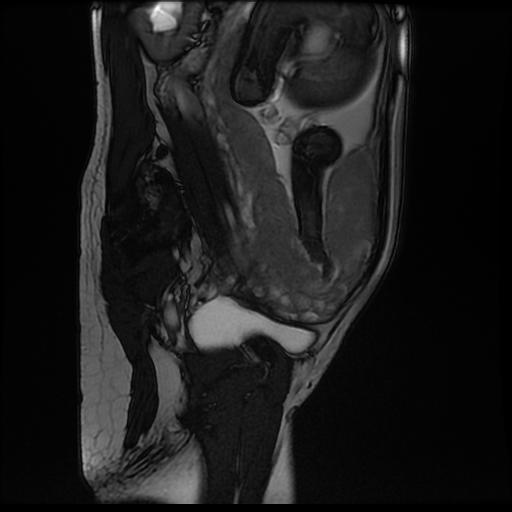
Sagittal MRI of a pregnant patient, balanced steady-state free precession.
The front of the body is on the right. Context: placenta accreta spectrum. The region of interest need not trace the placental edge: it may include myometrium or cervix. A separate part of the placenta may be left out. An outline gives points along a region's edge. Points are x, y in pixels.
From top to bottom the region of interest for placenta accreta covers roughly 60% of the picture. It fills about 8% of the picture.
{"region of interest for placenta accreta": "outline 240,20 226,20 218,26 201,90 242,222 240,287 287,318 329,319 366,268 379,237 381,183 374,160 364,148 335,171 328,195 327,227 329,245 342,271 331,288 318,294 314,286 319,272 300,257 291,209 264,135 252,116 228,103 224,79"}